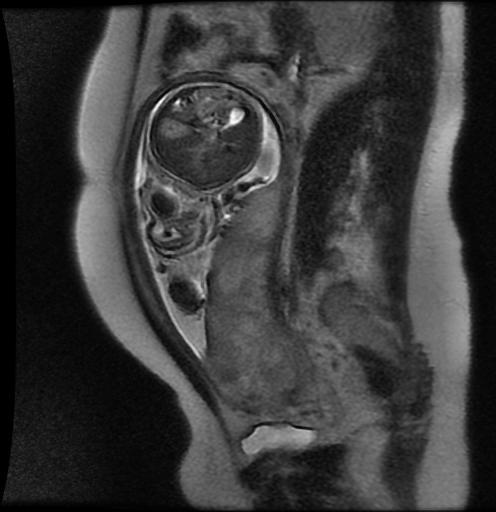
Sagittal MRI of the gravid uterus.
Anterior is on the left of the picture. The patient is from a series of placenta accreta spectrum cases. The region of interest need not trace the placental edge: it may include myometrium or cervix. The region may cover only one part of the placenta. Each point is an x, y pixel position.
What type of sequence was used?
Single-shot fast spin echo.
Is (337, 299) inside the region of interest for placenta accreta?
No, it is outside.
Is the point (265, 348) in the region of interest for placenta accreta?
Yes, it is inside.
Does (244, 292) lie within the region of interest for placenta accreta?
Yes, it lies within the region.